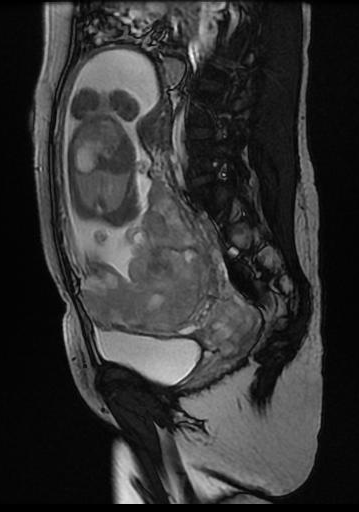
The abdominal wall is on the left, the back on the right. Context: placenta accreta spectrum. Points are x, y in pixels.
Sagittal MRI of a pregnant patient, BTFE (balanced gradient echo).
Position of the paraspinal muscle: (275, 40) and (261, 133).
Position of the amniotic fluid: (132, 72).
Position of the fetal trunk: (101, 129).
Position of the placenta: (183, 269) and (175, 317).
Position of the gluteal muscle: (272, 357).
Position of the maternal bladder: (170, 366).
Position of the pubic bone: (111, 388).
Position of the subcutaneous fat: (236, 440).